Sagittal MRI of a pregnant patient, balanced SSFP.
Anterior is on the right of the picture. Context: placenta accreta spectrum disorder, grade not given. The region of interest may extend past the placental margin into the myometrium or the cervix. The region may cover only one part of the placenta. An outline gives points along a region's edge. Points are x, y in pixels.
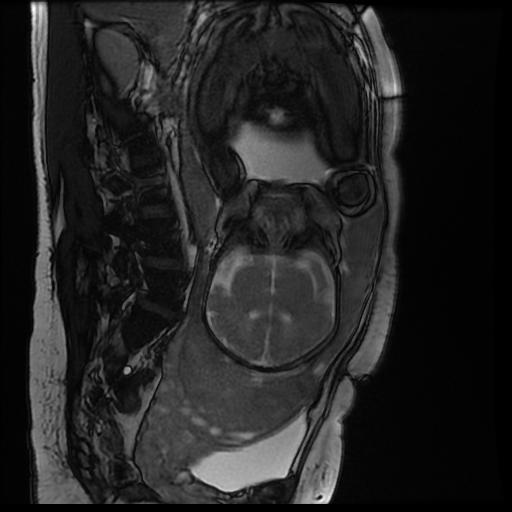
- The placental region of interest fills about 7% of the picture.
Placental region of interest: outline 379,201 341,219 338,330 303,372 253,374 210,345 198,324 195,284 190,316 168,349 166,374 141,437 140,449 154,471 270,436 311,403 366,302 385,214.